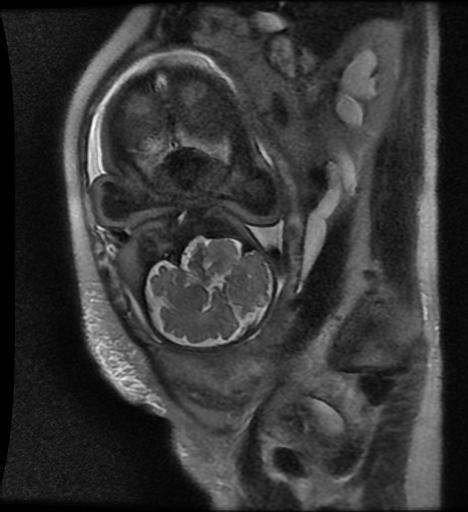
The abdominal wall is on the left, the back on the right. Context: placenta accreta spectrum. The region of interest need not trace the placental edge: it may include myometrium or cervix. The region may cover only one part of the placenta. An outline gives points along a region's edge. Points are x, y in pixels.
Sagittal MRI of the gravid uterus, single-shot TSE.
Position of the placenta accreta region of interest: outline 290,280 295,294 294,328 279,359 258,378 244,403 210,403 160,375 159,349 165,346 201,353 233,349 253,340.
- The region takes up about 3% of the picture's area.